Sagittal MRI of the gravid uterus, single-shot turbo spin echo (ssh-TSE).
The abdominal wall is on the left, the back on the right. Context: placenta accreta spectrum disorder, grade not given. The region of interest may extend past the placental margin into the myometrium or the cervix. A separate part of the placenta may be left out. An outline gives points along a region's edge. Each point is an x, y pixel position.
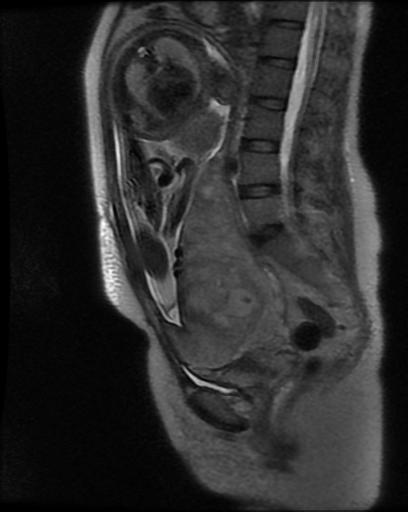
Position of the placental region of interest: outline (226, 149) (238, 218) (282, 288) (277, 344) (293, 357) (278, 386) (256, 390) (189, 370) (159, 323) (183, 325) (178, 272) (184, 224) (202, 172).
The region spans about 45% of the picture's height.